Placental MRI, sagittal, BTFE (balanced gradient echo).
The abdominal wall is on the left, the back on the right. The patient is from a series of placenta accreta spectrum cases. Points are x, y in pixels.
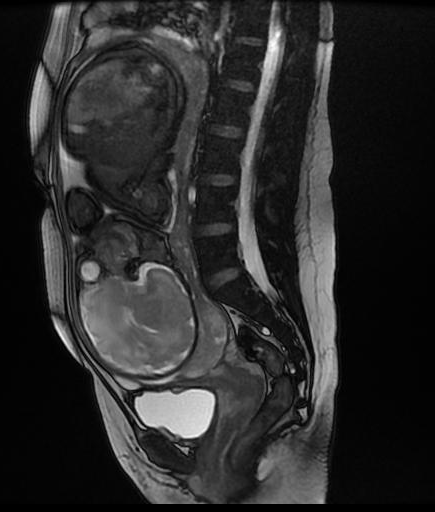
Position of the fetal trunk: (104, 93) and (116, 153).
Position of the maternal vertebral body: (214, 204).
Position of the fetal brain: (152, 310).
Position of the cervix: (244, 385).
Position of the maternal bladder: (188, 416).